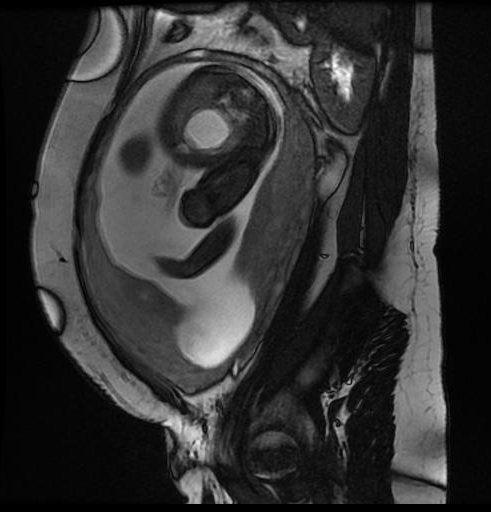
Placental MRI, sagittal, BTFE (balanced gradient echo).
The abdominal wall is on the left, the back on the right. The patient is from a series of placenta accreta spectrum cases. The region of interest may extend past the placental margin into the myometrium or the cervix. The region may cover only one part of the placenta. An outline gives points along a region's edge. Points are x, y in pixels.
Position of the placenta accreta region of interest: outline 286,104 296,107 315,146 317,177 307,233 260,345 233,373 229,371 216,384 189,392 142,363 101,320 89,296 82,269 80,221 91,171 95,164 95,214 104,248 117,267 181,306 175,334 181,352 198,365 233,355 253,326 255,306 234,260 254,196 277,152.
The region takes up about 8% of the picture's area.